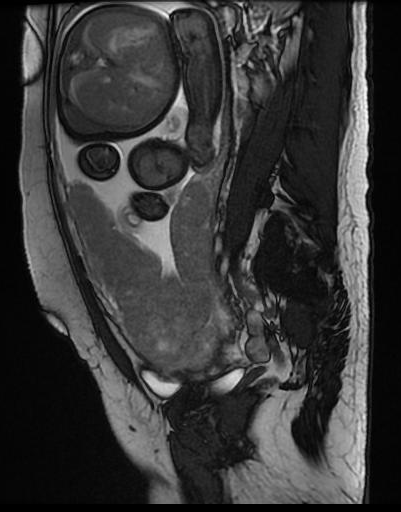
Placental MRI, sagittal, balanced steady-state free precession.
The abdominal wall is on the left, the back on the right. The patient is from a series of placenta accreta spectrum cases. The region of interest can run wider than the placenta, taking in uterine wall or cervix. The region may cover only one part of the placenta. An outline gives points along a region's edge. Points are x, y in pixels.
The placenta accreta region of interest takes up about 9% of the picture's area. From top to bottom the region covers roughly 40% of the picture.
{"placenta accreta region of interest": "outline 201,178 220,183 212,260 228,329 204,367 164,371 138,355 105,312 70,227 68,195 75,185 87,184 111,213 112,228 157,260 165,281 183,284 173,257 172,208 187,182"}